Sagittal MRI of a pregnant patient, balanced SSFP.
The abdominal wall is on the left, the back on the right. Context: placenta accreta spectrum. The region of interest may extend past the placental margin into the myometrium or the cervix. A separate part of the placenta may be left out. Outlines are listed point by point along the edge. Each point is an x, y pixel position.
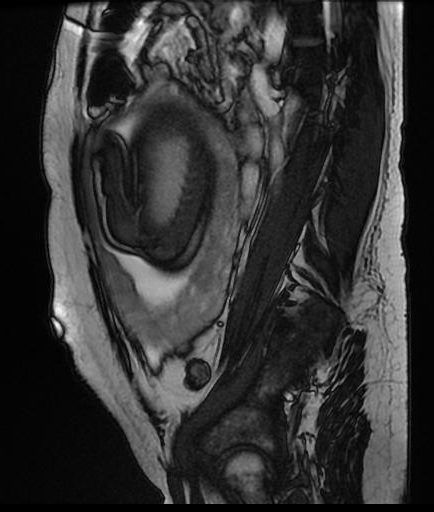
Placental region of interest: outline 196,104 221,125 235,155 237,237 224,304 204,331 171,351 145,348 113,307 96,255 96,240 127,275 144,307 163,307 191,279 209,244 219,197 219,158.
- The region spans about 50% of the picture's height.